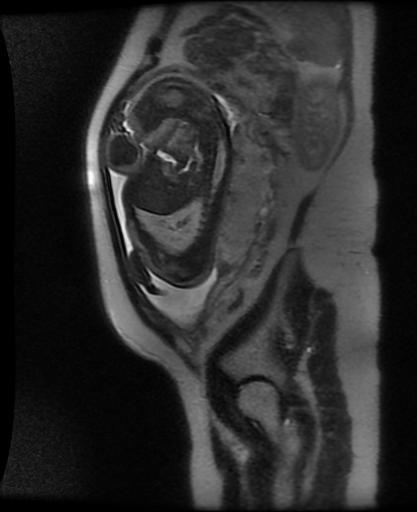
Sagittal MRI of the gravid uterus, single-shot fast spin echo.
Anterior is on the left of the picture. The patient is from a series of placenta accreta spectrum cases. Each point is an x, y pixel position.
Subcutaneous fat: (354, 195).
Placenta: (235, 234).
Amniotic fluid: (181, 305).
Gluteal muscle: (320, 331).
Hip or thigh muscle: (261, 469).